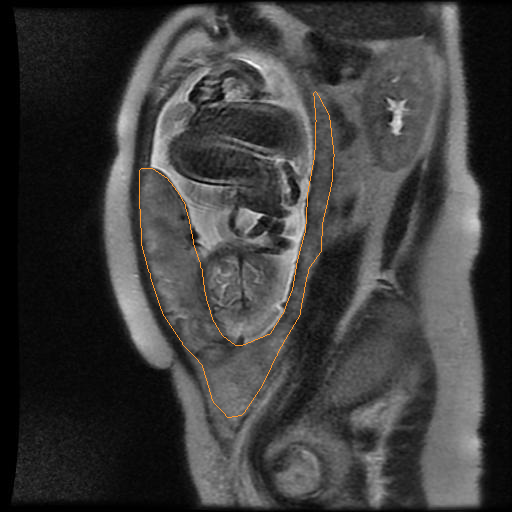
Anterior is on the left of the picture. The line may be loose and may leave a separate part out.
Sagittal MRI of a pregnant patient, single-shot turbo spin echo (ssh-TSE), with an outline drawn in.
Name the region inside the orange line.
The placenta accreta region of interest. It takes up about 6% of the picture's area. From top to bottom the region covers roughly 65% of the picture.